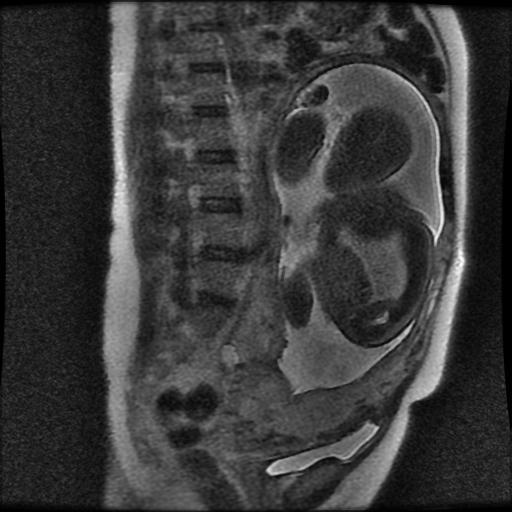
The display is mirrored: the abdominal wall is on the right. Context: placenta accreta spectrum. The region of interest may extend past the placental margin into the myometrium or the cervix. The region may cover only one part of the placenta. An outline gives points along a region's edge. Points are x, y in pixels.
Placental MRI, sagittal, two sequences at about the same level.
Image 1, single-shot turbo spin echo: placenta accreta region of interest, outline (271, 189) (256, 219) (257, 262) (219, 364) (220, 407) (214, 426) (217, 441) (263, 454) (325, 444) (387, 410) (406, 387) (423, 343) (442, 245) (433, 260) (418, 315) (383, 360) (338, 387) (297, 394) (278, 372) (277, 212).
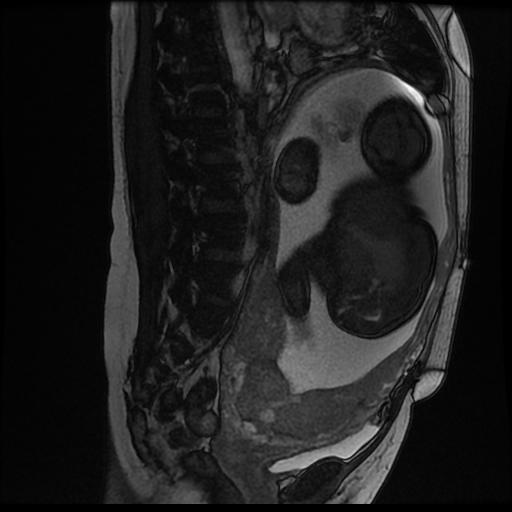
Image 2, BTFE (balanced gradient echo): region of interest, outline (454, 230) (414, 338) (361, 380) (298, 397) (287, 392) (275, 361) (283, 319) (274, 260) (264, 251) (255, 258) (220, 357) (219, 421) (211, 443) (227, 470) (250, 470) (338, 441) (386, 402) (424, 347) (453, 255).